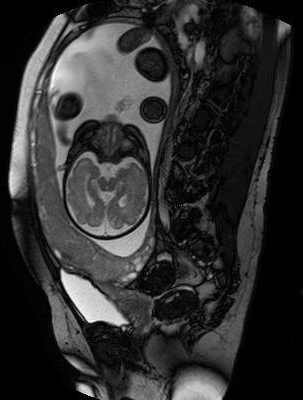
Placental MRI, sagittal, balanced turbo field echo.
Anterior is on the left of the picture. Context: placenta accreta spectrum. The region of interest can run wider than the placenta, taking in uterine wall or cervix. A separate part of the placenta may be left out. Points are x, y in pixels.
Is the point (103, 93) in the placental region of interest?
No, it lies outside the region.
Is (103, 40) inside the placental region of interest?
No, it lies outside the region.
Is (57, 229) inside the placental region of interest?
Yes, it lies within the region.